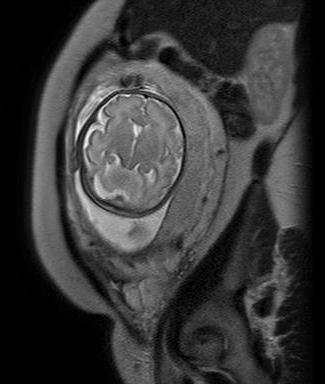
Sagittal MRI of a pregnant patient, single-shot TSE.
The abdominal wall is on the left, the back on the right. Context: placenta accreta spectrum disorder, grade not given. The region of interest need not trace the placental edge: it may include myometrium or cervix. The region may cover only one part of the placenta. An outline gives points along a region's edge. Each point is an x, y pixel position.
Position of the placenta accreta region of interest: outline 149,62 195,86 216,112 226,142 222,191 204,237 181,269 160,283 123,282 104,272 119,258 141,253 154,242 187,170 189,142 183,119 142,70.
The region takes up about 8% of the picture's area. It is at most about 20% as thick as it is long.